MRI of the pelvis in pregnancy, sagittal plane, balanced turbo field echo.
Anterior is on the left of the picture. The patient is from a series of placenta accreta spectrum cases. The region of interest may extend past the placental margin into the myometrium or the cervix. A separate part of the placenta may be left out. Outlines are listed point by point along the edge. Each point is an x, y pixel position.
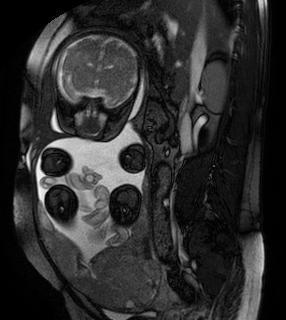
- The region of interest for placenta accreta takes up about 7% of the picture's area.
Region of interest for placenta accreta: outline 150,180 152,233 161,272 158,288 144,310 122,311 98,304 80,292 47,254 36,224 36,199 53,229 90,262 130,237.